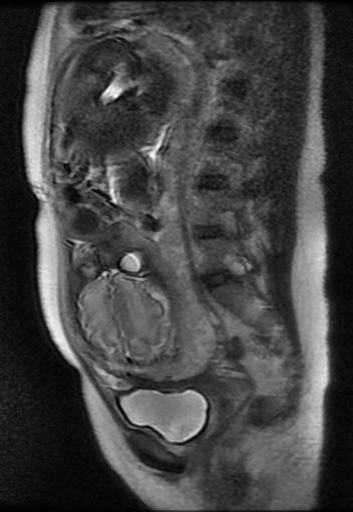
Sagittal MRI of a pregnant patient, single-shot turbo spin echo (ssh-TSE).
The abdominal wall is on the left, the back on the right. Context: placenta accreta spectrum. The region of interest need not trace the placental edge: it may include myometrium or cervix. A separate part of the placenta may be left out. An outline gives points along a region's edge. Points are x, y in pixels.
At its thickest the placenta accreta region of interest measures about 20% of its long extent. It fills about 5% of the picture.
{"placenta accreta region of interest": "outline 164,167 177,180 184,235 199,291 226,334 223,364 244,370 253,387 239,410 222,417 216,396 202,383 167,384 141,378 163,372 177,354 179,330 162,246"}